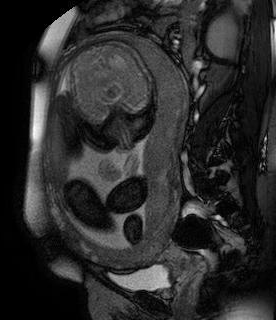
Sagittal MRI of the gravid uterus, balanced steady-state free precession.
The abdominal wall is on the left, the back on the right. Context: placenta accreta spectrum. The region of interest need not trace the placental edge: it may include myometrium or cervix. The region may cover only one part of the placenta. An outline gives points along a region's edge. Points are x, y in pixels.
The placenta accreta region of interest takes up about 9% of the picture's area.
Placenta accreta region of interest: outline 130,32 161,46 182,71 187,86 187,121 179,152 178,217 161,253 147,267 138,269 106,267 86,239 122,251 145,238 149,200 145,159 158,120 159,85 141,52 122,37.